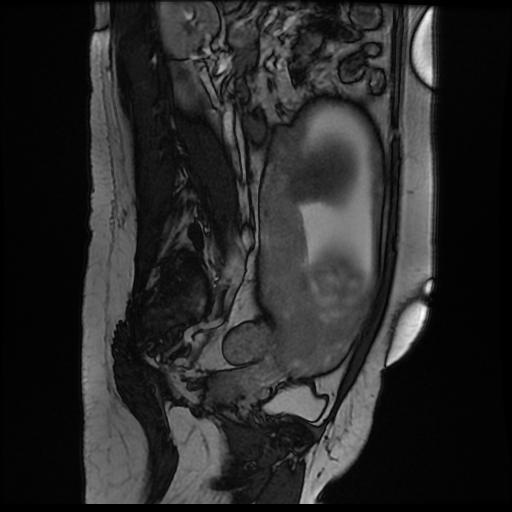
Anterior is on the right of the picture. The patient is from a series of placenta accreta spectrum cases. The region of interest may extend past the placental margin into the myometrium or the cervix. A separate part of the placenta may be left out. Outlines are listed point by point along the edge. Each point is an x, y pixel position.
Sagittal MRI of the gravid uterus, balanced turbo field echo.
- At its thickest the placenta accreta region of interest measures about 30% of its long extent.
- It fills about 4% of the picture.
Position of the placenta accreta region of interest: outline 274,186 263,187 260,196 256,294 271,316 268,352 289,376 304,378 342,360 369,314 372,288 350,313 333,322 316,318 301,217 288,194.